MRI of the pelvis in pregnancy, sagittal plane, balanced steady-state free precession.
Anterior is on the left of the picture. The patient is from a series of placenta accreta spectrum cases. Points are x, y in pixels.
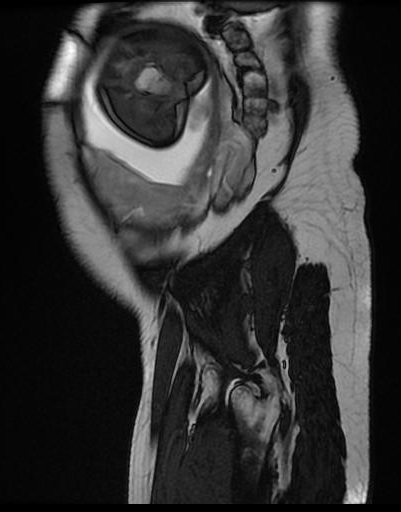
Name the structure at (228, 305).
Iliopsoas muscle.
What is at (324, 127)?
Subcutaneous fat.
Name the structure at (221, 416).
Hip or thigh muscle.
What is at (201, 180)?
Placenta.
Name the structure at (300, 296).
Gluteal muscle.